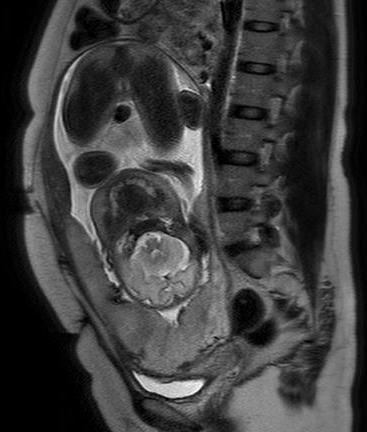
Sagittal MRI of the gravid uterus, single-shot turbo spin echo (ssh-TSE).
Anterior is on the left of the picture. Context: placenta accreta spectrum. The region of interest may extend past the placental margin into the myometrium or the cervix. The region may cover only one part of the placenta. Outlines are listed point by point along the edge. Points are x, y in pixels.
Position of the placenta accreta region of interest: outline (208, 191) (215, 243) (229, 284) (225, 339) (240, 339) (247, 345) (245, 355) (241, 364) (223, 377) (163, 375) (142, 369) (97, 315) (73, 274) (60, 244) (66, 215) (87, 233) (92, 252) (115, 297) (147, 308) (179, 327) (181, 315) (211, 279) (208, 240) (192, 207) (197, 197).
The region spans about 45% of the picture's height. It fills about 8% of the picture.